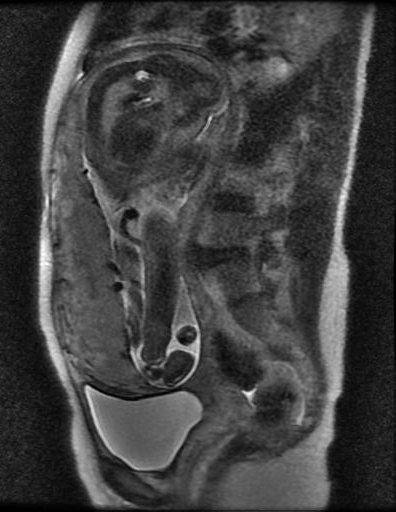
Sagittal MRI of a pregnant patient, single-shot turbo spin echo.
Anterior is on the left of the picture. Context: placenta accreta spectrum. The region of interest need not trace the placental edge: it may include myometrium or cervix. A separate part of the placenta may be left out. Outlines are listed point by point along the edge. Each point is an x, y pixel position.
Measurements: The placental region of interest is at most about 20% as thick as it is long.
Placental region of interest: outline 69,95 76,105 84,170 107,233 128,357 145,381 178,388 171,392 129,398 94,385 78,370 58,334 53,310 49,170.